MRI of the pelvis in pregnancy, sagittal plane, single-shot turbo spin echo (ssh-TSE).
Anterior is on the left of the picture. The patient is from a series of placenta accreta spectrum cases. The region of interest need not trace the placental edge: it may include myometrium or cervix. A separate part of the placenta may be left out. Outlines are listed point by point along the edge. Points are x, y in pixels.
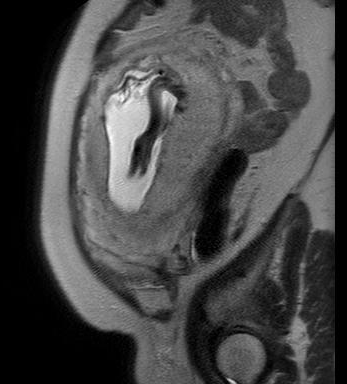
Measurements: From top to bottom the placental region of interest covers roughly 55% of the picture. It fills about 11% of the picture.
Position of the placental region of interest: outline 170,45 200,53 217,72 225,91 222,130 174,254 140,263 114,254 87,235 75,193 77,124 90,97 104,129 103,195 119,213 140,213 165,138 189,106 187,85 161,57.